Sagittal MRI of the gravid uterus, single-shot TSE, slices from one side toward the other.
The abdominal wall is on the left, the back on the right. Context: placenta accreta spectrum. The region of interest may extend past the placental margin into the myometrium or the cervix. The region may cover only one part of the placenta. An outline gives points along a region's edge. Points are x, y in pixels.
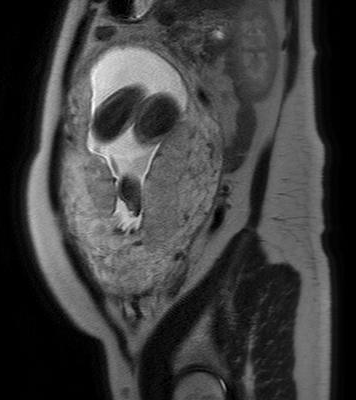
Image 1: placenta accreta region of interest, outline 206,114 218,119 218,185 191,244 174,272 155,289 106,294 64,227 56,196 61,155 67,146 105,161 114,184 106,221 111,231 128,239 143,229 145,185 154,155 178,124.
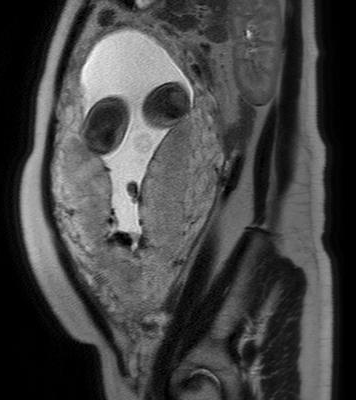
Image 2: region of interest, outline 214,106 219,106 223,151 209,218 158,309 138,320 115,319 78,270 58,231 49,177 55,133 74,139 105,167 109,248 132,259 143,243 139,209 155,150 171,130 198,110.
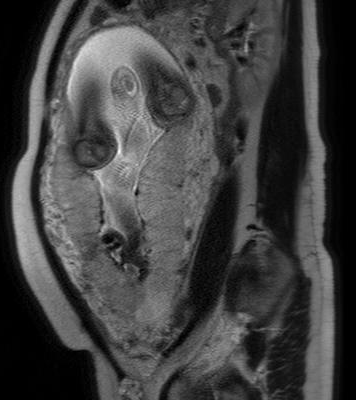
Image 3: region of interest, outline 212,106 213,191 180,281 170,336 154,355 131,354 104,334 51,247 38,204 40,171 60,137 77,166 95,179 100,198 95,243 140,291 146,284 149,253 136,207 138,175 146,156 172,125.
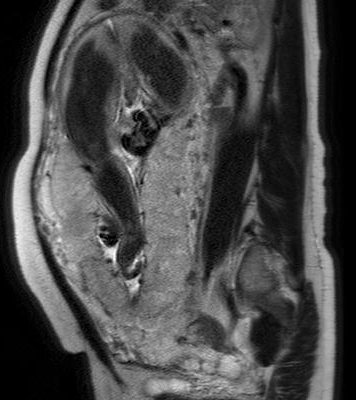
Image 4: region of interest, outline 193,118 210,118 210,126 209,167 195,229 190,321 177,352 165,365 124,362 85,313 40,227 35,193 39,159 57,128 94,196 92,241 134,308 144,280 144,169 171,123.
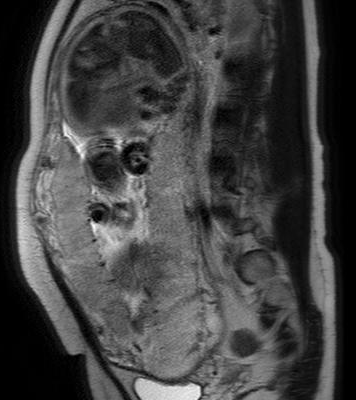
Image 5: region of interest, outline 193,125 199,236 224,332 206,359 179,383 123,366 99,346 41,233 34,185 46,149 63,139 82,167 85,221 92,239 126,317 136,324 158,280 146,205 154,143 159,133.
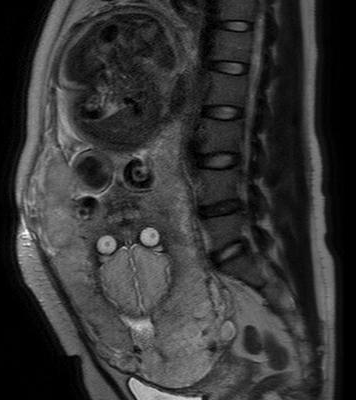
Image 6: region of interest, outline 187,131 182,165 207,263 227,290 235,332 198,382 174,389 123,372 102,358 33,239 23,197 28,171 53,146 73,176 71,209 82,231 99,300 133,333 141,338 154,335 153,320 170,302 178,262 168,209 155,178 156,151 166,136.
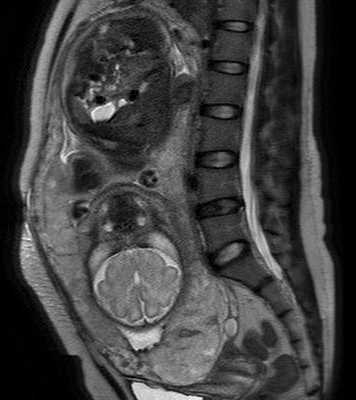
Image 7: region of interest, outline 185,109 192,113 190,207 204,262 228,284 236,302 236,332 228,340 262,364 255,387 240,397 221,398 117,369 47,262 34,220 31,197 40,171 53,157 61,160 68,180 66,210 90,292 128,350 150,352 176,316 189,275 160,178 160,150.
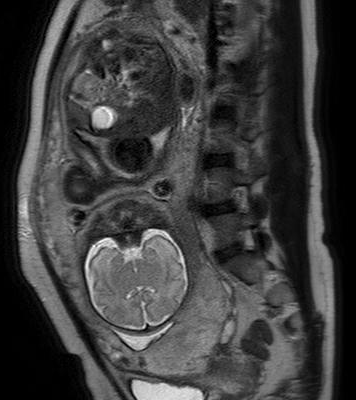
Image 8: region of interest, outline 197,115 201,130 193,174 193,215 203,249 215,271 232,286 235,300 236,321 232,337 220,350 227,354 259,357 257,393 239,398 208,387 146,376 115,366 71,305 43,250 36,223 36,180 51,158 56,189 66,223 71,228 73,252 95,317 132,351 139,352 157,341 191,301 197,278 172,213 173,182 168,173.
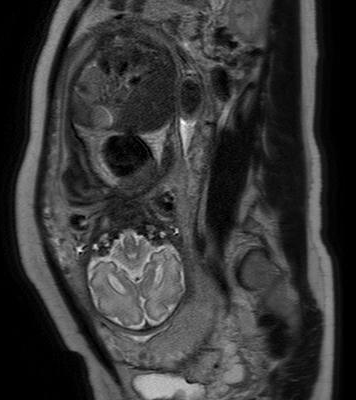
Image 9: region of interest, outline 200,145 204,145 207,150 193,234 201,268 212,287 213,321 194,357 177,369 170,373 137,369 114,358 97,335 57,263 39,214 44,190 53,175 67,214 70,236 93,319 122,340 140,345 155,333 168,329 179,315 190,291 188,254 177,195 183,187 189,155.